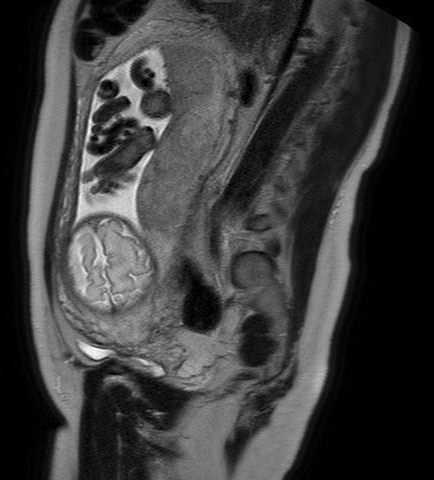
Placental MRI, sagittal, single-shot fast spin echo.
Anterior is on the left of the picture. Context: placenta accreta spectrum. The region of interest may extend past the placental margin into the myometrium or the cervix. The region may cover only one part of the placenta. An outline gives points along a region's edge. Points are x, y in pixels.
Placental region of interest: outline 162,18 203,25 221,38 232,53 237,104 182,253 157,285 159,260 145,234 138,189 175,114.
- The region is at most about 25% as thick as it is long.
- It takes up about 7% of the picture's area.